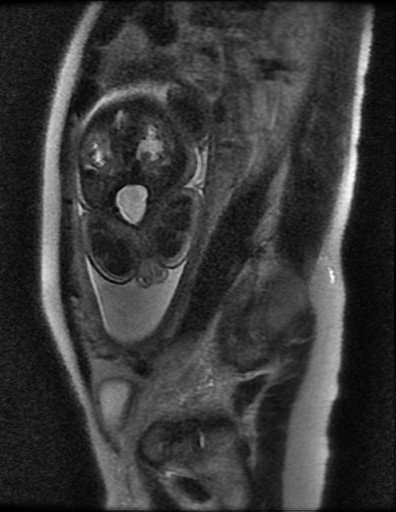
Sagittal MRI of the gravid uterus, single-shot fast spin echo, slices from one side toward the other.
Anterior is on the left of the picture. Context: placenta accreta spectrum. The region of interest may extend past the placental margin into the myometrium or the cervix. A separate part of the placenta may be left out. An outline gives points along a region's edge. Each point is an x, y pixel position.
Image 1: placental region of interest, outline 73,137 71,168 81,251 105,329 119,342 132,345 160,332 176,329 146,370 137,371 104,356 75,321 65,277 67,167.
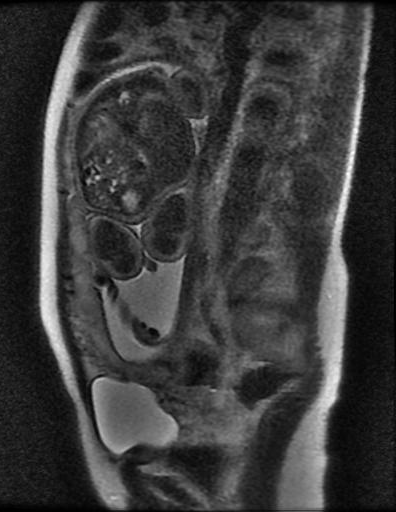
Image 2: region of interest, outline 72,106 77,189 93,252 104,320 113,347 131,366 166,365 169,377 156,385 125,382 109,376 85,356 66,323 62,272 62,152.
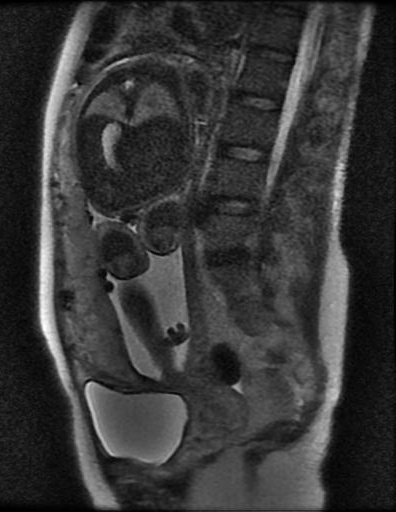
Image 3: region of interest, outline 76,88 67,115 70,164 84,196 93,249 110,309 137,372 171,385 177,392 174,393 127,393 113,389 94,380 67,345 58,294 59,248 51,189 51,155 62,111 69,93.
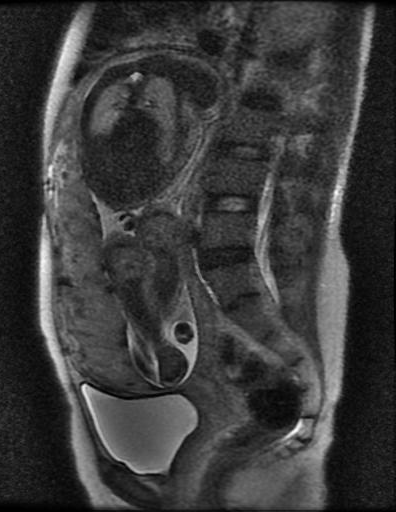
Image 4: region of interest, outline 74,93 83,183 98,219 98,254 124,320 133,369 158,385 176,386 202,349 241,395 249,416 238,424 212,427 177,392 110,392 84,376 68,352 56,307 45,181 48,154.
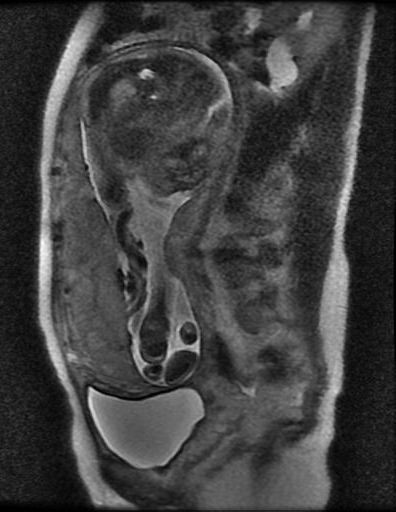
Image 5: region of interest, outline 74,81 84,181 116,253 130,353 139,375 167,387 159,394 134,399 93,388 55,314 51,155.
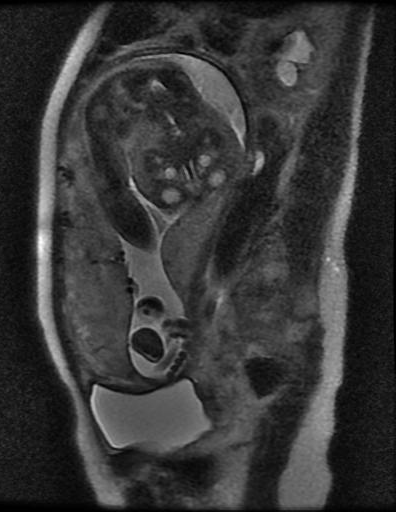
Image 6: region of interest, outline 80,105 91,181 118,235 131,289 129,358 137,371 164,381 160,387 116,389 94,378 71,344 55,196 68,124.
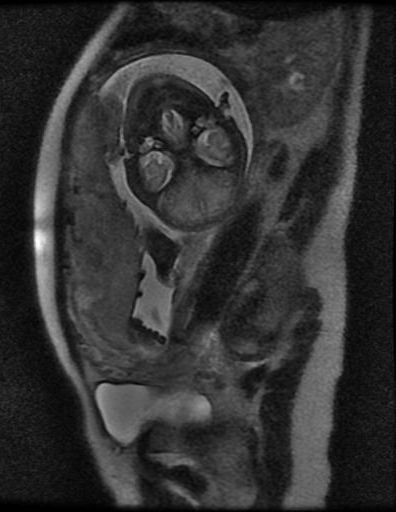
Image 7: region of interest, outline 92,97 104,124 110,176 132,219 139,252 129,323 159,345 184,345 197,353 187,369 117,379 90,361 72,333 66,290 69,154 77,120.
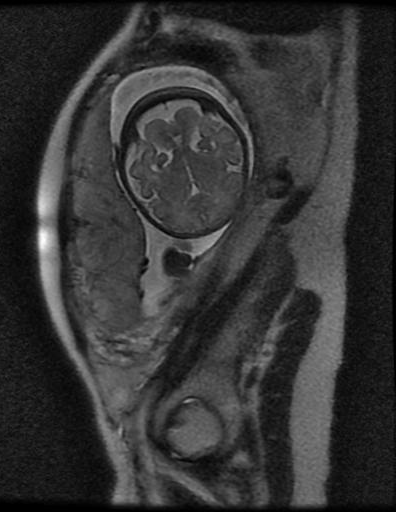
Image 8: region of interest, outline 111,86 105,120 109,159 116,184 141,229 139,311 147,319 156,318 151,350 129,364 105,354 85,336 71,305 68,266 68,208 78,127 91,100.
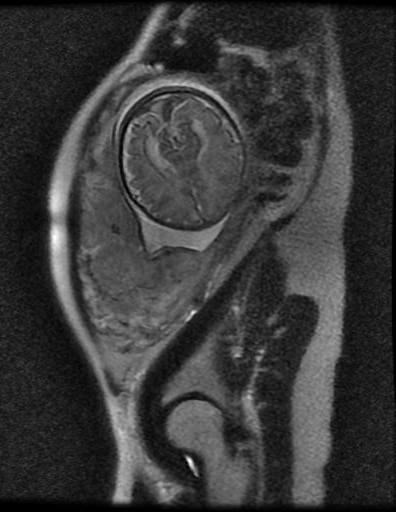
Image 9: region of interest, outline 116,100 112,162 141,245 147,253 215,250 221,259 199,309 157,347 139,354 121,353 99,338 76,267 80,169 97,120.
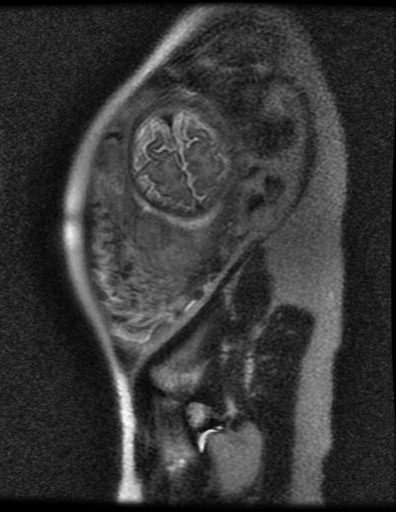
Image 10: region of interest, outline 125,124 126,188 143,213 189,228 215,219 214,270 203,291 143,334 110,314 97,290 89,238 89,197 102,147.